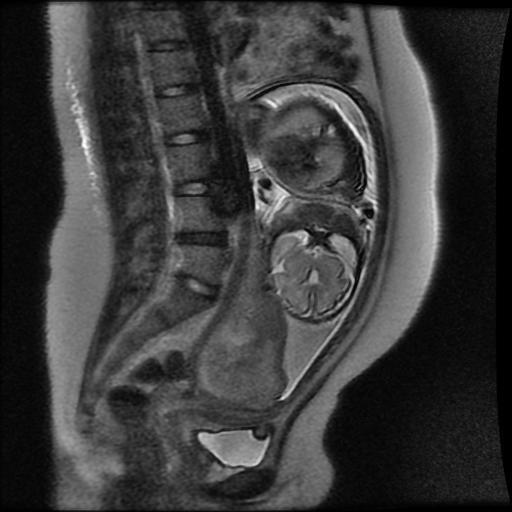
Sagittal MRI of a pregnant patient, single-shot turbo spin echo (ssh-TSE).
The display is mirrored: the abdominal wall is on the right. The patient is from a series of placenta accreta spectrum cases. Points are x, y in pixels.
Fetal trunk: (331, 159).
Subcutaneous fat: (423, 233) and (83, 271).
Fetal brain: (333, 282).
Placenta: (236, 382).